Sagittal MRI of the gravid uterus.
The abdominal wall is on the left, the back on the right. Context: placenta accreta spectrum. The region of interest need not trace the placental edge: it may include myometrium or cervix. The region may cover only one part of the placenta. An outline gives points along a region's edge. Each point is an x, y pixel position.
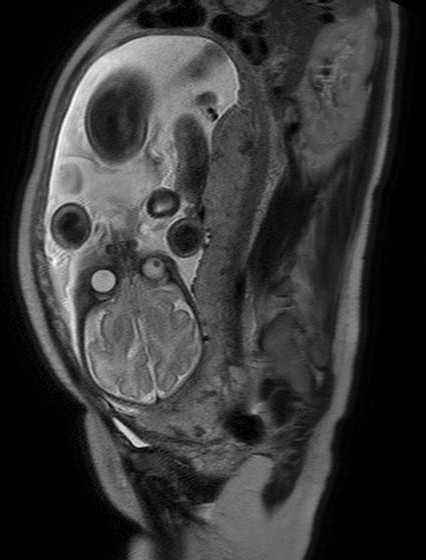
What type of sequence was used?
Single-shot fast spin echo.
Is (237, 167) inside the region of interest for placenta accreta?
Yes.
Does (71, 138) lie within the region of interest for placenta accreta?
No, it lies outside the region.
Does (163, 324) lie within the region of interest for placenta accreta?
No, it lies outside the region.
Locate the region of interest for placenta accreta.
Region of interest for placenta accreta: outline (240, 103) (261, 116) (268, 134) (266, 165) (230, 297) (228, 344) (247, 393) (220, 416) (222, 436) (198, 445) (147, 433) (123, 416) (145, 418) (164, 409) (204, 374) (207, 334) (195, 293) (195, 276) (210, 233) (204, 193) (214, 123).